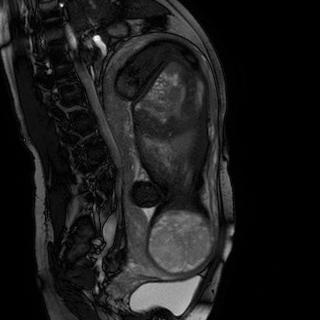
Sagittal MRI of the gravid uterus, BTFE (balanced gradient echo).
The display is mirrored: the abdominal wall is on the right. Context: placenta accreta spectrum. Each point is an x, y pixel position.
Position of the fetal limb: (143, 61).
Position of the paraspinal muscle: (46, 115), (56, 157) and (59, 197).
Position of the fetal trunk: (165, 151).
Position of the fetal brain: (193, 248).
Position of the maternal bladder: (177, 295).